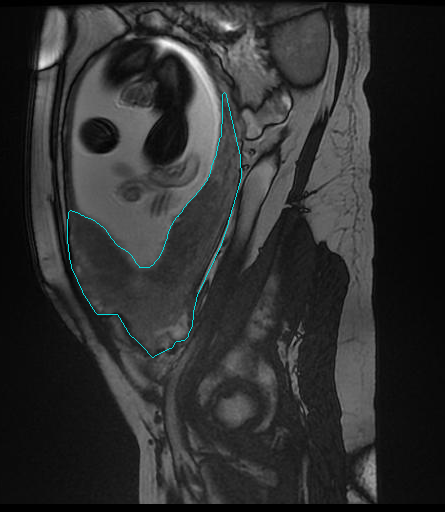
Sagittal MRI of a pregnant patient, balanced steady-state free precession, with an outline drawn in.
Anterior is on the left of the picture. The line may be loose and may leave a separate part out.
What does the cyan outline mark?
The region of interest for placenta accreta. It takes up about 6% of the picture's area.